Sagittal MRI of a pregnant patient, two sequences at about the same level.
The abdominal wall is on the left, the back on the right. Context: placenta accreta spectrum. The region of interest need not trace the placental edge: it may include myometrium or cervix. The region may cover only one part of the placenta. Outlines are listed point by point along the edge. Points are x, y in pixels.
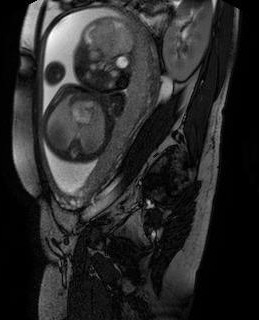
Image 1, BTFE (balanced gradient echo): placental region of interest, outline (134, 16) (145, 27) (156, 52) (158, 86) (153, 103) (148, 116) (133, 136) (113, 180) (90, 204) (82, 209) (72, 209) (72, 203) (108, 149) (134, 80).
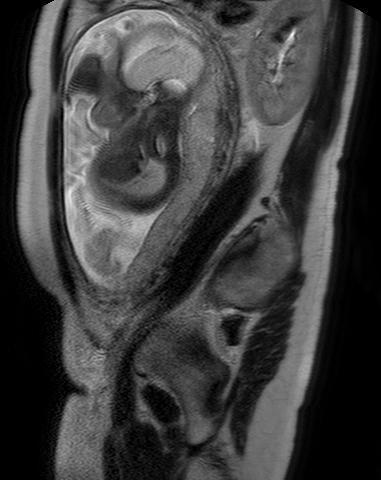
Image 2, single-shot turbo spin echo: region of interest, outline (207, 31) (229, 61) (238, 107) (238, 127) (224, 179) (177, 247) (166, 277) (155, 292) (122, 307) (135, 254) (155, 219) (187, 180) (187, 118) (206, 64).